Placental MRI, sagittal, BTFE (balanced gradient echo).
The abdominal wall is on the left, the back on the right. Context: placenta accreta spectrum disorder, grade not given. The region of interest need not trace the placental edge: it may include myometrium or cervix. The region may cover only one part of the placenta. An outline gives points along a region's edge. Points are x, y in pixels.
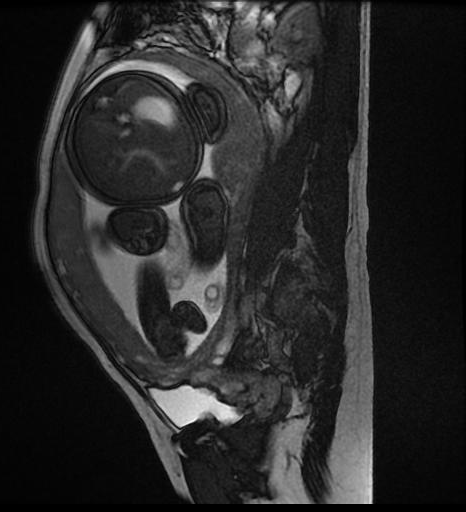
- From top to bottom the placental region of interest covers roughly 65% of the picture.
Placental region of interest: outline 146,49 183,52 228,73 252,100 264,131 265,163 251,198 237,270 238,331 217,379 198,386 185,381 166,387 134,373 79,316 51,261 46,216 60,158 77,188 91,259 123,318 156,360 192,355 222,310 228,294 227,237 233,193 221,177 215,151 231,124 230,105 218,89 181,68 124,57.